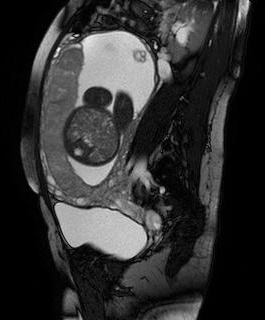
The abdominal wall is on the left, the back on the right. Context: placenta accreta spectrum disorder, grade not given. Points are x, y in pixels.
Sagittal MRI of a pregnant patient, BTFE (balanced gradient echo).
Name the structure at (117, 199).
Placenta.
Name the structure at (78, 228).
Maternal bladder.
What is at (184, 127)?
Iliopsoas muscle.
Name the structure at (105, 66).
Amniotic fluid.